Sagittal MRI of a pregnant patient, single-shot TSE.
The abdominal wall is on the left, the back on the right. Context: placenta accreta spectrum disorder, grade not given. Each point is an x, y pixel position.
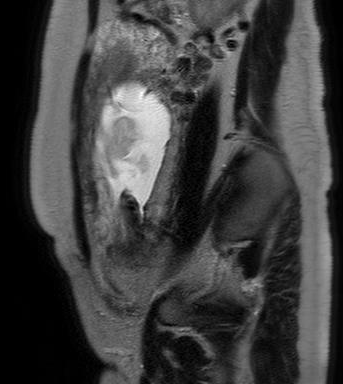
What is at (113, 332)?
Subcutaneous fat.
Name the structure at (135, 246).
Myometrium.
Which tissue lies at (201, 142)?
Iliopsoas muscle.
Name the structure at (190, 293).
Femoral head.
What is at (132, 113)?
Amniotic fluid.